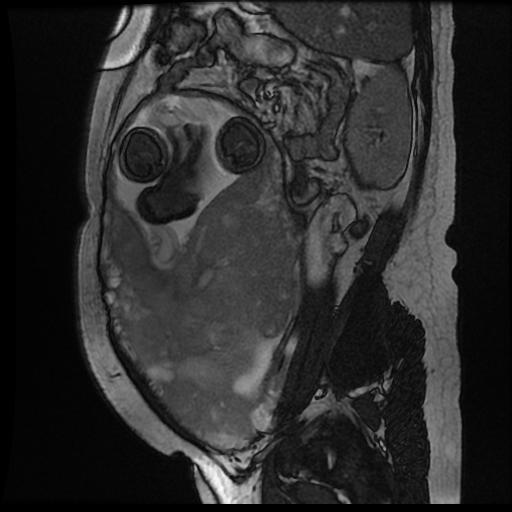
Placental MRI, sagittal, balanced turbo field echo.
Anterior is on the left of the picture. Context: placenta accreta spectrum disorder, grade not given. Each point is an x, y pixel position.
Position of the maternal liver: (360, 40).
Position of the maternal kidney: (386, 95) and (386, 161).
Position of the fetal limb: (240, 141).
Position of the placenta: (149, 282) and (244, 312).
Position of the iliopsoas muscle: (326, 353).
Position of the subcutaneous fat: (216, 472).
Position of the gluteal muscle: (407, 472).